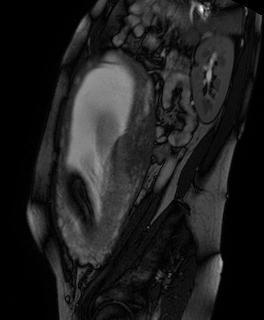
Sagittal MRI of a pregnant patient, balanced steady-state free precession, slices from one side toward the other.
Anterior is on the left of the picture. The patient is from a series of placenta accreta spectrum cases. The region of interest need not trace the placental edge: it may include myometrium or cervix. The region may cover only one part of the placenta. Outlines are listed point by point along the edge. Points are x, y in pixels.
Image 1: placenta accreta region of interest, outline 145,129 155,129 152,154 123,226 99,265 79,263 70,255 61,234 60,209 82,237 94,239 104,213 103,195 118,142.
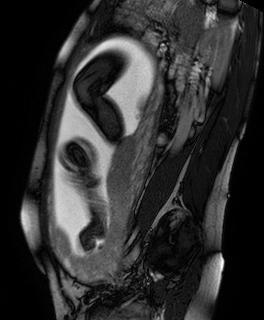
Image 2: region of interest, outline 146,129 154,129 156,132 154,151 148,174 129,218 122,248 121,271 116,279 96,284 83,283 57,260 51,248 49,232 54,227 61,228 69,252 80,258 86,258 104,246 109,238 112,222 112,203 106,178 118,144 122,138.
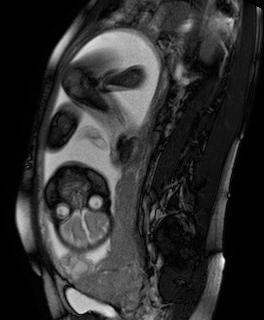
Image 3: region of interest, outline 149,121 154,137 151,161 141,183 139,238 144,273 153,287 153,303 146,312 126,314 83,293 76,279 85,277 111,247 116,187 125,169 138,158 143,129.
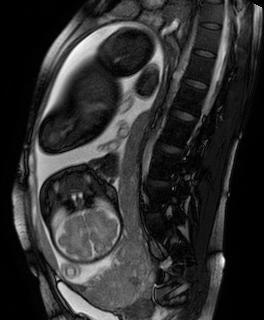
Image 4: region of interest, outline 151,109 154,112 142,149 139,206 145,239 154,260 154,277 149,298 152,308 150,315 133,316 99,307 60,280 36,243 35,224 37,219 40,221 59,271 66,281 82,285 110,272 127,236 118,183 124,150 136,119.
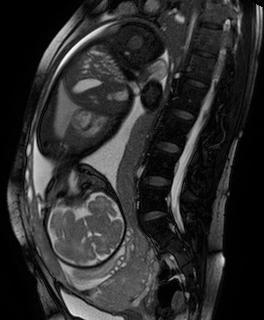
Image 5: region of interest, outline 150,111 158,111 159,115 136,168 136,198 139,229 156,254 159,267 153,290 155,316 129,319 123,314 93,305 49,273 37,252 26,218 32,199 36,198 37,220 70,286 76,290 88,291 114,277 129,256 134,234 134,225 125,215 119,197 118,169 137,119.
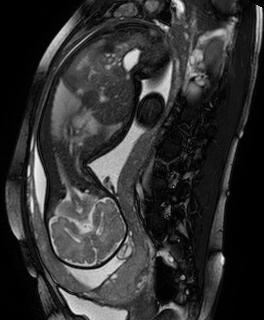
Image 6: region of interest, outline 159,125 143,157 133,200 152,246 154,261 150,285 155,306 154,312 145,316 128,316 125,307 105,305 93,298 83,297 63,289 54,281 35,245 32,212 34,202 50,251 57,262 80,284 90,289 100,284 133,252 135,241 117,194 118,186 137,137.
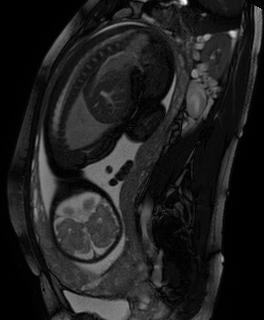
Image 7: region of interest, outline 172,109 172,128 166,143 135,195 135,219 148,265 144,280 151,287 150,301 135,307 125,297 87,295 68,288 45,262 33,232 33,212 38,198 45,214 52,245 60,255 80,270 104,275 123,255 125,247 121,208 124,180 138,161 138,149 148,141.
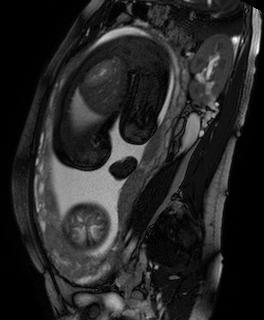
Image 8: region of interest, outline 165,123 173,128 167,151 163,163 138,193 128,214 121,262 110,277 93,283 74,282 59,272 41,245 32,185 40,153 46,144 48,173 63,242 78,256 101,259 114,242 118,229 116,211 127,179 144,157 155,133.
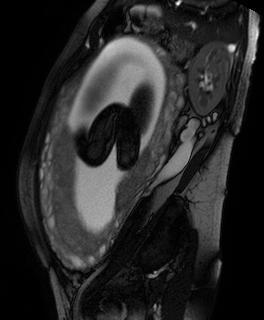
Image 9: region of interest, outline 64,126 71,137 73,201 79,221 88,232 108,228 115,194 148,145 159,158 141,201 131,207 97,266 86,272 68,269 48,245 40,206 42,163 58,129.
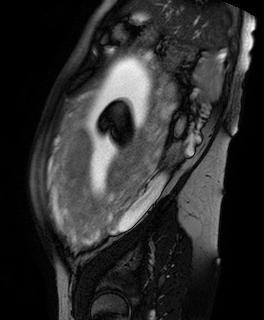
Image 10: region of interest, outline 68,128 86,133 90,141 87,182 95,200 108,195 106,168 139,133 153,134 161,143 143,193 102,239 81,251 73,251 60,236 45,200 50,147.
The region is largest on image 10.